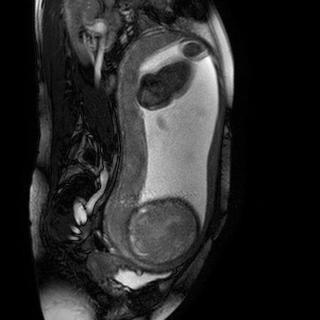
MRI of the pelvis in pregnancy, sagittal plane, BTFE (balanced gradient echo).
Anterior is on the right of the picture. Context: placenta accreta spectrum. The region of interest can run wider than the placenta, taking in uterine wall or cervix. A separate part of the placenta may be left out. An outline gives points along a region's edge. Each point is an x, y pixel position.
Position of the region of interest for placenta accreta: outline 181,31 152,31 142,34 129,44 122,58 116,85 120,153 102,215 102,237 108,251 90,254 87,260 94,271 105,274 112,273 120,265 135,269 143,267 129,256 122,234 125,213 137,196 145,170 144,132 132,97 132,77 139,62 149,52 182,37.
- At its thickest the region measures about 10% of its long extent.